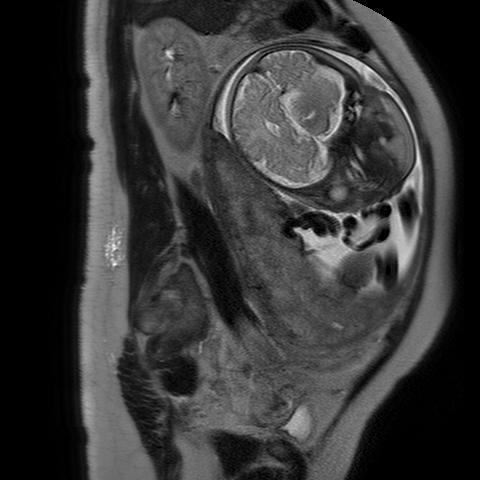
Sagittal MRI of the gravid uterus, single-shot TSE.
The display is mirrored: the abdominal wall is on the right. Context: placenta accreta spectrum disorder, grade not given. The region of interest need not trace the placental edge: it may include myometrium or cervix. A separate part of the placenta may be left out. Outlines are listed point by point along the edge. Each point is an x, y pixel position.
- The placenta accreta region of interest spans about 50% of the picture's height.
Position of the placenta accreta region of interest: outline (209, 128) (203, 129) (204, 167) (213, 201) (244, 297) (270, 343) (284, 360) (315, 368) (363, 351) (402, 291) (339, 301) (323, 296) (301, 252) (279, 229) (285, 209).